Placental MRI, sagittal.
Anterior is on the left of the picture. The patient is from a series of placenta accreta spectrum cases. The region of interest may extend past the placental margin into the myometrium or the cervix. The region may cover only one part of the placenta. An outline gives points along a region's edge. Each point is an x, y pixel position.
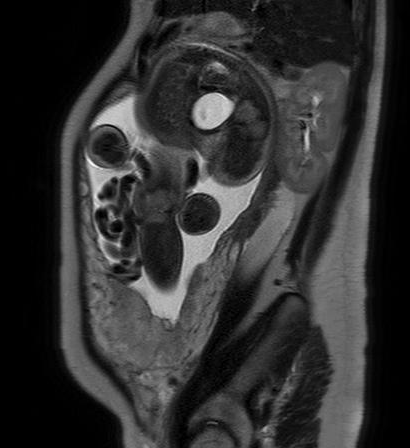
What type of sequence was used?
Single-shot turbo spin echo.
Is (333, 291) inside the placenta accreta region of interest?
No, it lies outside the region.
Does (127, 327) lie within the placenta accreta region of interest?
Yes, it lies within the region.
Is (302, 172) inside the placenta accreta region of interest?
No, it lies outside the region.
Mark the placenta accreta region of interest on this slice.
Placenta accreta region of interest: outline 225,259 236,261 194,366 171,380 132,378 109,358 89,305 105,281 137,292 149,312 176,334 197,265.